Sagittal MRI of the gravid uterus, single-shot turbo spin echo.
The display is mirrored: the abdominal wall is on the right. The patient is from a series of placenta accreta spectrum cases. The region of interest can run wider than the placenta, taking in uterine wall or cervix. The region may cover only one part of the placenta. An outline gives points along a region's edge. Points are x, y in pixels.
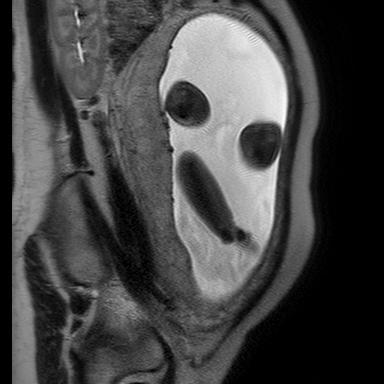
At its thickest the placental region of interest measures about 15% of its long extent. It takes up about 8% of the picture's area.
{"placental region of interest": "outline 185,10 159,25 118,71 110,114 120,161 141,212 161,285 176,312 197,321 213,313 197,302 188,258 173,226 169,147 155,95 168,43"}